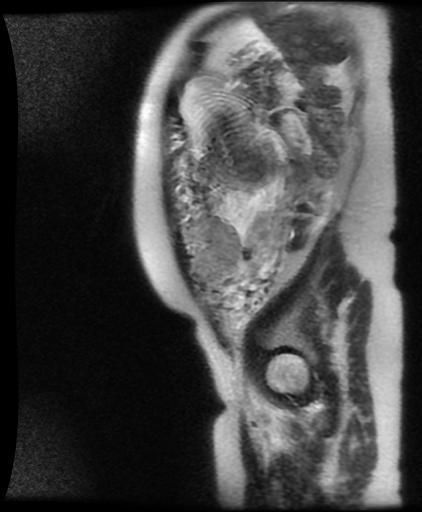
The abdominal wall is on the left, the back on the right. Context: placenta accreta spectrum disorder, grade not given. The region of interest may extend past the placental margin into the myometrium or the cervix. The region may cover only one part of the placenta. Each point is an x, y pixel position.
Placental MRI, sagittal.
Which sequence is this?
Single-shot TSE.
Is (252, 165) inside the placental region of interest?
No, it is outside.
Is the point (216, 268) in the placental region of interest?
Yes.
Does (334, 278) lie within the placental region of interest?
No.